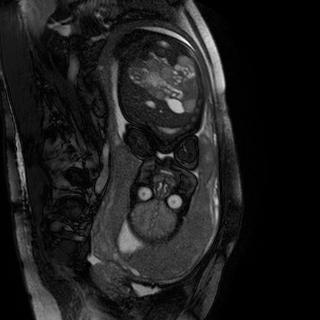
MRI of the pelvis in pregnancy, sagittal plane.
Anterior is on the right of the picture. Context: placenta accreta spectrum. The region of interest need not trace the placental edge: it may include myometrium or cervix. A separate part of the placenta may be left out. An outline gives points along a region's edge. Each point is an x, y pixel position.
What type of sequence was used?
BTFE (balanced gradient echo).
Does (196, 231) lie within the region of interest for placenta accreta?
Yes.
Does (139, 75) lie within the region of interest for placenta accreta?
No.
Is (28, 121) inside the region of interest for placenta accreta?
No, it lies outside the region.
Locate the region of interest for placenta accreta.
Region of interest for placenta accreta: outline 205,135 200,139 200,184 179,233 164,243 136,251 127,260 116,245 117,228 125,215 127,186 139,160 113,137 108,188 90,225 90,238 98,256 119,262 139,279 153,281 179,278 196,267 209,251 219,222 216,153 213,140.